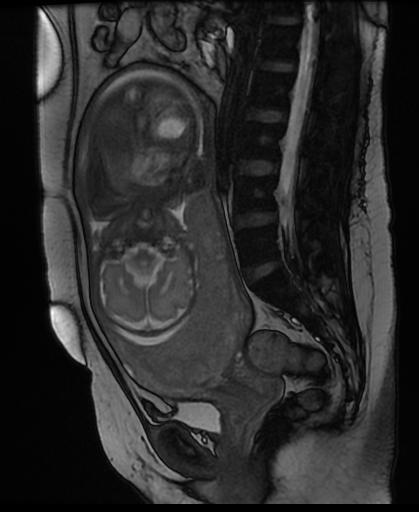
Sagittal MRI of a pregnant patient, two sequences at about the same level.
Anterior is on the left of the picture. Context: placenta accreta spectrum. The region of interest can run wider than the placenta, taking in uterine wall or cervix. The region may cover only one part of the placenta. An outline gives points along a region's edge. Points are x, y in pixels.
Image 1, BTFE (balanced gradient echo): placenta accreta region of interest, outline 208,191 221,202 252,311 243,352 251,368 283,378 280,400 257,425 238,422 212,402 175,400 140,386 103,330 141,346 160,345 183,327 199,292 199,256 186,212 189,198.
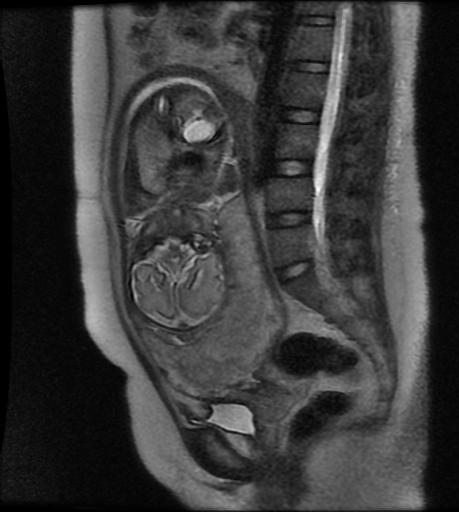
Image 2, single-shot turbo spin echo: region of interest, outline 246,191 264,267 281,302 283,323 270,348 271,365 296,378 309,378 306,394 276,419 261,419 240,401 211,401 182,390 145,346 141,332 152,333 166,345 190,347 220,322 229,307 231,279 218,213 225,203.